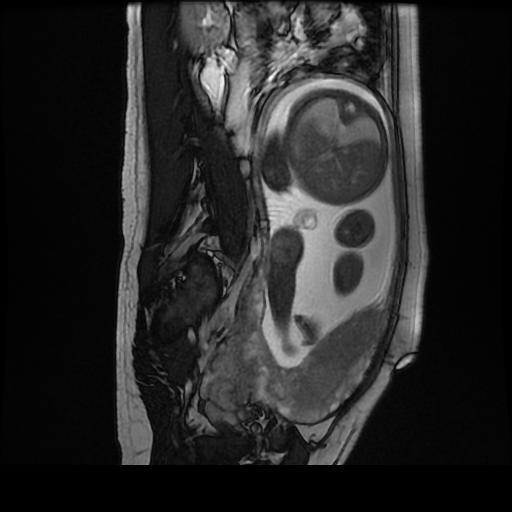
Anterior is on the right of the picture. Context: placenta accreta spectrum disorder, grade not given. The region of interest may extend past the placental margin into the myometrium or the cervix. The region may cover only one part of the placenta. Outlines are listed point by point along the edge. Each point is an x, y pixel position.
Sagittal MRI of a pregnant patient, balanced turbo field echo.
{"placental region of interest": "outline (259, 256) (229, 333) (203, 370) (203, 400) (222, 410) (256, 401) (299, 425) (324, 422) (348, 402) (378, 355) (390, 312) (370, 309) (292, 366) (276, 368) (264, 352) (260, 316) (268, 281)"}
From top to bottom the region covers roughly 35% of the picture.